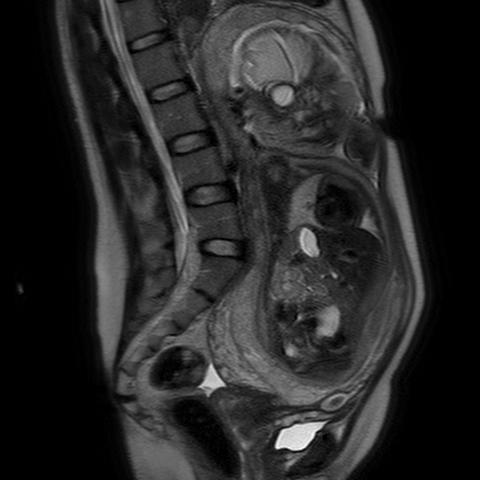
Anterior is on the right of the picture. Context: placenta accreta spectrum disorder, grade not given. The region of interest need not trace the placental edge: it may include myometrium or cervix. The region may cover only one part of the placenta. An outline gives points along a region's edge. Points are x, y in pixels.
Placental MRI, sagittal, single-shot fast spin echo.
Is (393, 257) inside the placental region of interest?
No.
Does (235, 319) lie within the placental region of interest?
Yes.
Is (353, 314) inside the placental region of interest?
No, it lies outside the region.
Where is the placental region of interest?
Placental region of interest: outline (280, 2) (224, 11) (208, 30) (203, 51) (206, 81) (238, 153) (248, 242) (246, 271) (218, 300) (207, 335) (221, 371) (234, 385) (218, 391) (215, 408) (228, 430) (243, 436) (279, 415) (332, 408) (348, 401) (346, 395) (292, 380) (258, 344) (256, 291) (264, 267) (266, 231) (251, 152) (224, 88) (227, 50) (245, 28) (272, 19) (305, 23) (343, 52) (351, 41) (309, 7).